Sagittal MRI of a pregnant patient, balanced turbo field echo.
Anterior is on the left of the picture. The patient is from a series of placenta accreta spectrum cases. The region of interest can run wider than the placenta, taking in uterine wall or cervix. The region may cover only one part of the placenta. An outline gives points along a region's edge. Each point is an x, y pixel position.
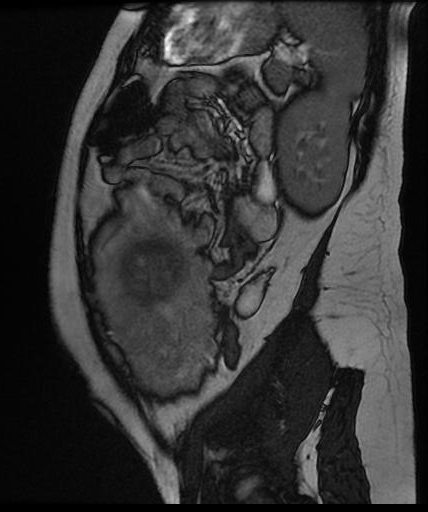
Position of the placenta accreta region of interest: outline (203, 258) (211, 267) (203, 280) (211, 285) (211, 302) (219, 313) (212, 330) (213, 363) (198, 371) (195, 389) (186, 394) (177, 391) (171, 400) (156, 398) (138, 381) (111, 336) (101, 300) (113, 285) (166, 322) (191, 270).
From top to bottom the region covers roughly 30% of the picture. It fills about 4% of the picture.